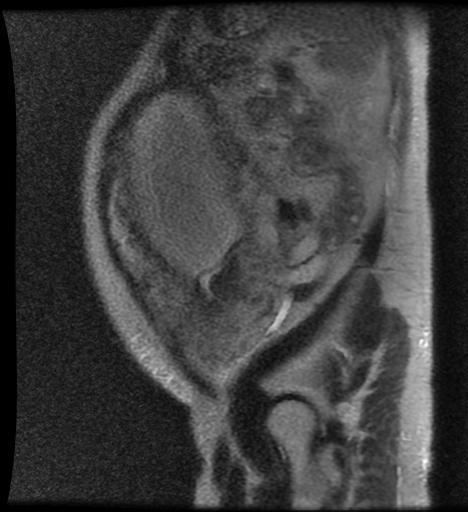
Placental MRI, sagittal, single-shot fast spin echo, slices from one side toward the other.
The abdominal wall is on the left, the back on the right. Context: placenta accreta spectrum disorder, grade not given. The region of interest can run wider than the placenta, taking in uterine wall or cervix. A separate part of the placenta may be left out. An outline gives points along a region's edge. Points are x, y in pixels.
Image 1: placenta accreta region of interest, outline 262,218 272,233 276,304 267,333 248,352 218,368 191,357 164,327 134,272 131,247 206,305 223,308 235,303 245,255.
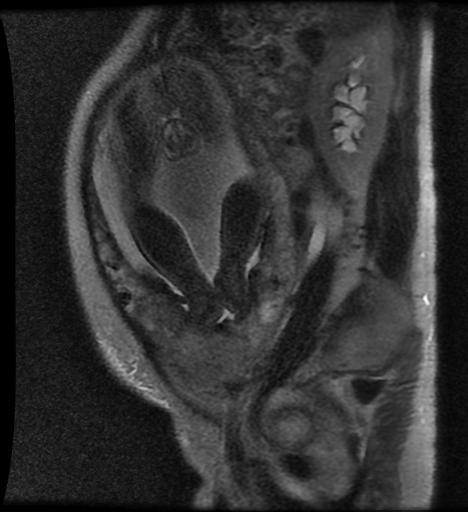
Image 2: region of interest, outline 278,177 294,240 282,327 263,358 234,381 198,386 147,339 138,310 144,280 184,304 200,327 229,327 246,317 257,261 268,251.
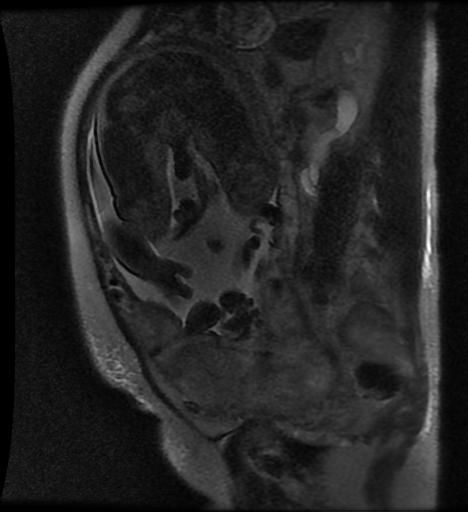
Image 3: region of interest, outline 290,176 298,285 322,320 333,360 353,392 356,417 343,432 189,410 129,329 105,281 160,305 185,331 254,337 263,323 260,267 279,233.
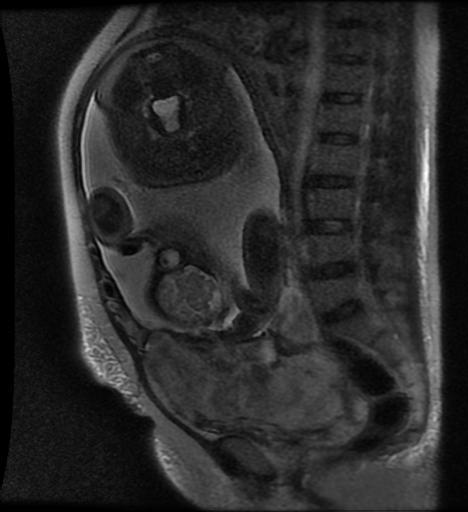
Image 4: region of interest, outline 293,262 317,328 367,416 345,439 292,445 209,430 180,414 149,374 144,350 153,332 216,345 255,339 273,323.
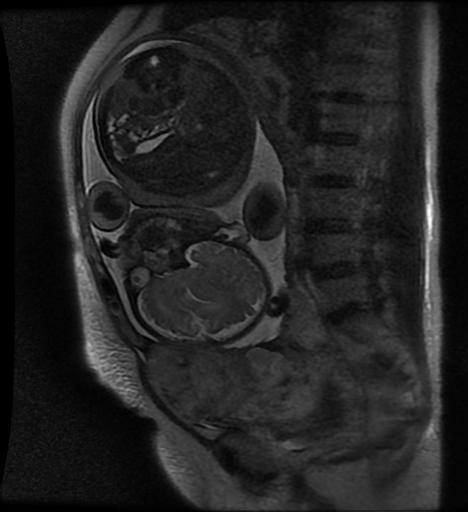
Image 5: region of interest, outline 298,277 306,279 355,382 361,426 333,439 278,440 269,432 178,413 146,369 150,344 193,350 270,344.
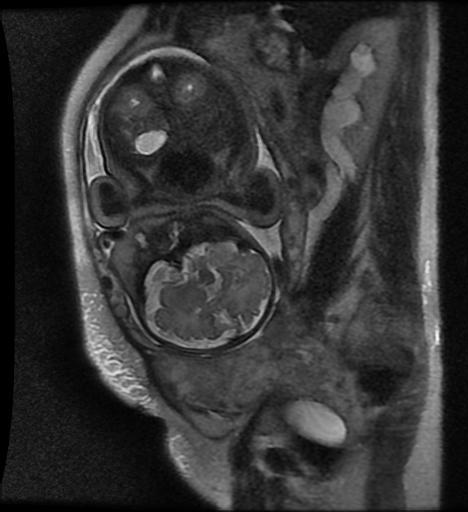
Image 6: region of interest, outline 289,295 303,312 303,342 265,395 239,413 223,413 169,394 154,372 152,352 220,356 258,338 277,301.